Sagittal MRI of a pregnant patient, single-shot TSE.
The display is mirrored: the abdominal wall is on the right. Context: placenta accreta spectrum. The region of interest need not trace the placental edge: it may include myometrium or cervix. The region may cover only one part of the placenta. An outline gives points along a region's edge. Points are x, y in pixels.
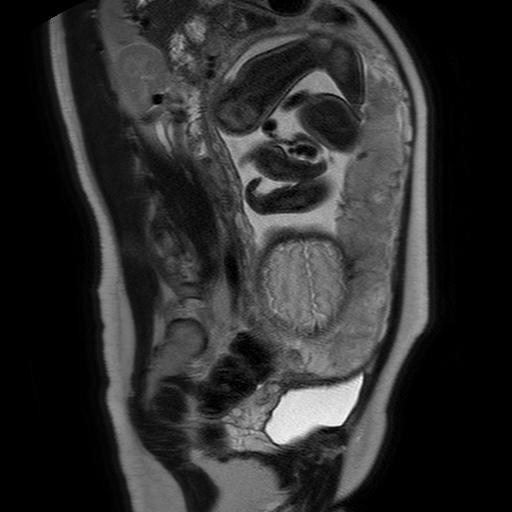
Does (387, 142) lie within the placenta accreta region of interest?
Yes, it is inside.
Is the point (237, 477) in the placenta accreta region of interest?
No.
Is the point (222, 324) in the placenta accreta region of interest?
No, it lies outside the region.
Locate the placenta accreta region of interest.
Placenta accreta region of interest: outline (371, 62) (367, 123) (340, 221) (353, 272) (347, 309) (315, 340) (271, 335) (287, 376) (305, 381) (349, 376) (388, 328) (411, 156) (411, 102) (398, 70).